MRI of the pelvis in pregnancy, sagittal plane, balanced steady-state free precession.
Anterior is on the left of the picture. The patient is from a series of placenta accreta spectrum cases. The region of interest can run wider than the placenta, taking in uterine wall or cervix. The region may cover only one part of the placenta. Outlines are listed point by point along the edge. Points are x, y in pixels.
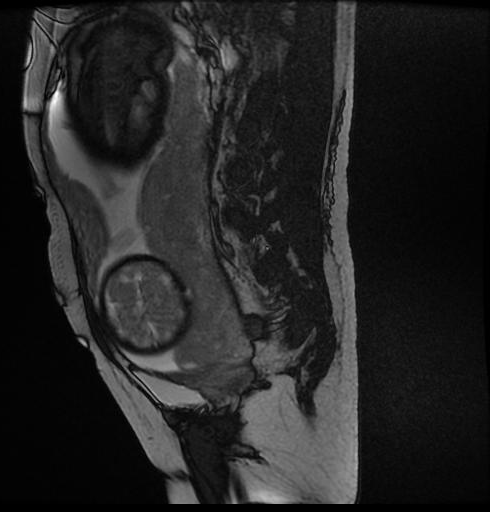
- At its thickest the placenta accreta region of interest measures about 20% of its long extent.
- It takes up about 7% of the picture's area.
Position of the placenta accreta region of interest: outline 184,57 208,72 208,223 254,350 250,383 233,395 205,394 168,375 181,372 174,350 194,321 194,298 176,266 149,248 140,214 142,186 165,144 176,66.